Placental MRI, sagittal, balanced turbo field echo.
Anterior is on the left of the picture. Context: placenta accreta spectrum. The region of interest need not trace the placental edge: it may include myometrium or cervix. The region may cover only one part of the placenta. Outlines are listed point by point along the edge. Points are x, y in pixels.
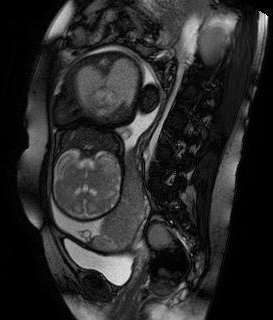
Placental region of interest: outline 132,148 142,148 142,175 150,206 142,238 145,243 135,253 94,252 89,240 101,234 105,218 122,198.
- The region spans about 35% of the picture's height.